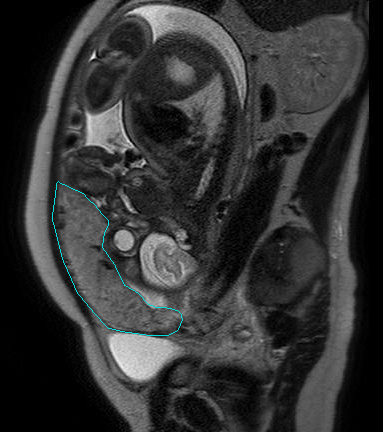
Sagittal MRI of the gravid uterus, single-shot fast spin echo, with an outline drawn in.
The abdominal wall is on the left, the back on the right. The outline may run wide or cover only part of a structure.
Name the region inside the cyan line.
The placenta accreta region of interest. It takes up about 4% of the picture's area. At its thickest the region measures about 25% of its long extent.